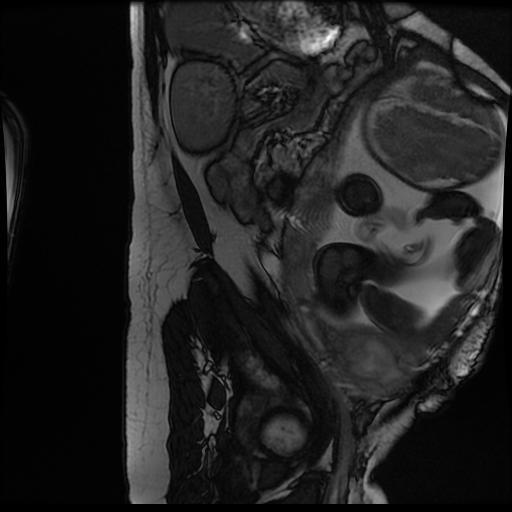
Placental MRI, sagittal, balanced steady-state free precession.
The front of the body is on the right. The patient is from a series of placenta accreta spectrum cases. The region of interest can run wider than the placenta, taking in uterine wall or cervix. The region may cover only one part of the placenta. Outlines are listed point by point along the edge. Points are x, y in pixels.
The placenta accreta region of interest fills about 5% of the picture. It spans about 50% of the picture's height.
Placenta accreta region of interest: outline 337,141 309,168 289,205 281,243 283,296 302,337 330,367 334,384 380,393 402,385 462,332 469,322 474,295 452,303 409,340 383,335 378,328 325,322 313,301 313,275 337,186.